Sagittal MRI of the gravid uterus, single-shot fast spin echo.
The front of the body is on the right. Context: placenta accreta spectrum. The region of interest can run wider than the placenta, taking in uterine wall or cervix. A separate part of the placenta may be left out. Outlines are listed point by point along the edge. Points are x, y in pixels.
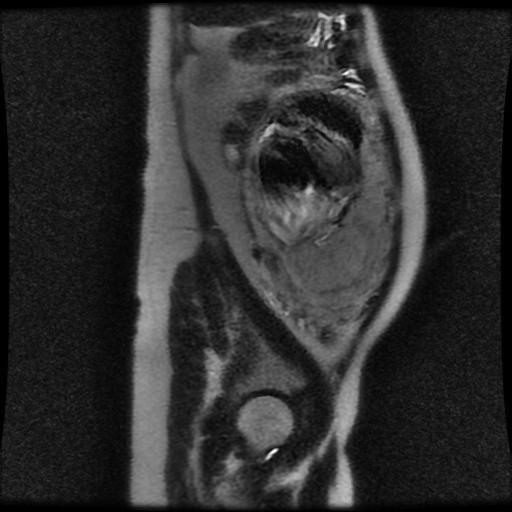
Position of the placental region of interest: outline 371,121 364,122 360,193 333,228 291,254 254,223 275,289 288,308 310,319 355,315 375,298 389,259 392,179.
- The region spans about 40% of the picture's height.
- It takes up about 5% of the picture's area.